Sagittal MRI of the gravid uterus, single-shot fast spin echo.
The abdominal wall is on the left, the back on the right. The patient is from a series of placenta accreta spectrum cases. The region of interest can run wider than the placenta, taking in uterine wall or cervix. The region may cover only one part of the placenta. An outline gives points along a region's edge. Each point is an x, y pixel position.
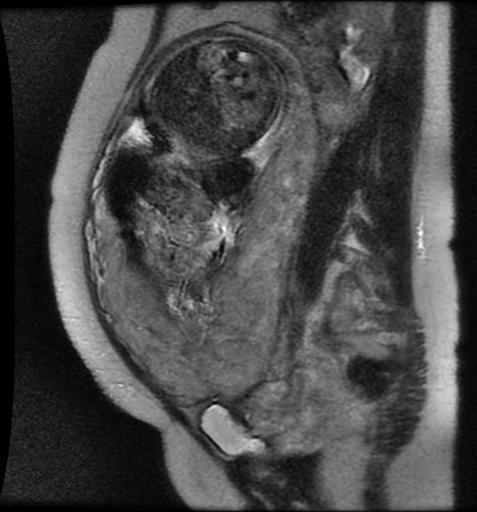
Position of the placenta accreta region of interest: outline (307, 85) (314, 128) (280, 308) (287, 390) (274, 413) (257, 418) (235, 415) (216, 400) (192, 405) (160, 387) (106, 321) (84, 238) (94, 197) (99, 184) (120, 256) (181, 327) (204, 336) (214, 284).
Measurements: The region takes up about 12% of the picture's area.